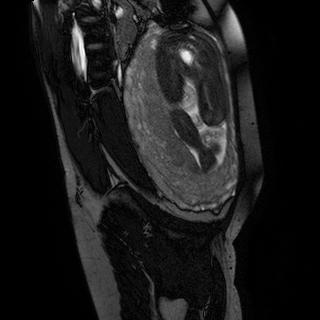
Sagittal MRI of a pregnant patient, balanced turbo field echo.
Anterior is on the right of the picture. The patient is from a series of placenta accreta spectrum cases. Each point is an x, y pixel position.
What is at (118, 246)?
Gluteal muscle.
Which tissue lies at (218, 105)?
Fetal limb.
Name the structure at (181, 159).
Placenta.
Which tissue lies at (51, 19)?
Paraspinal muscle.
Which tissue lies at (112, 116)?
Iliopsoas muscle.